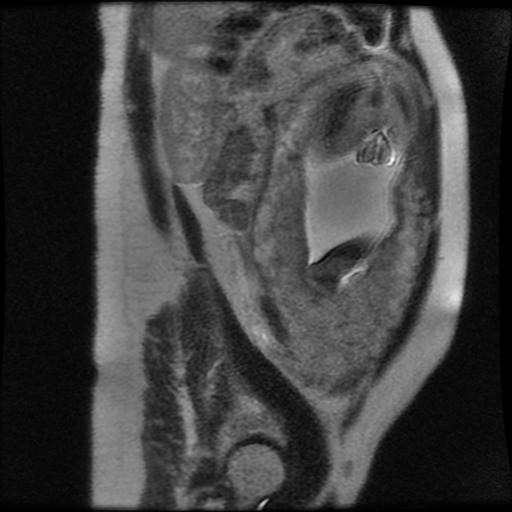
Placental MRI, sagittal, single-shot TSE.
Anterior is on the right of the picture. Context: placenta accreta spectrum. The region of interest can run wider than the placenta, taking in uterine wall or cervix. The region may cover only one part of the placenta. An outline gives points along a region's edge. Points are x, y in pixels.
{"placental region of interest": "outline 296,130 273,149 254,206 255,261 273,286 302,378 333,384 359,374 389,340 412,300 425,240 401,227 361,274 321,299 301,273 308,252"}
The region takes up about 7% of the picture's area.